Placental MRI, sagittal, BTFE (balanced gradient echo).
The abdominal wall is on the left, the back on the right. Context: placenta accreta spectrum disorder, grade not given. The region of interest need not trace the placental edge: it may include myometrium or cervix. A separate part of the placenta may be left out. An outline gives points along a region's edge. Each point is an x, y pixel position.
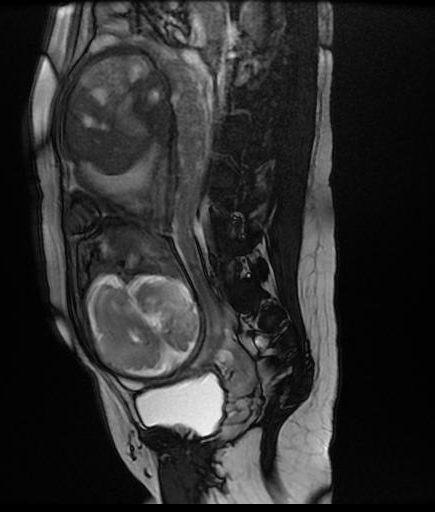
Position of the placenta accreta region of interest: outline 132,38 159,43 185,61 200,82 207,113 205,155 192,228 207,282 219,306 223,329 217,354 209,363 191,369 204,348 208,332 202,295 183,252 175,224 180,181 181,121 174,99 172,77 148,49.
The region is at most about 10% as thick as it is long.